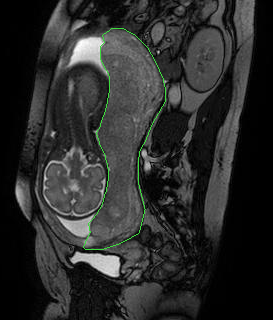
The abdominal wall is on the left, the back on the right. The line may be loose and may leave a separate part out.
MRI of the pelvis in pregnancy, sagittal plane, balanced SSFP, with an outline drawn in.
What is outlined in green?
The region of interest for placenta accreta. It fills about 10% of the picture. From top to bottom the region covers roughly 70% of the picture.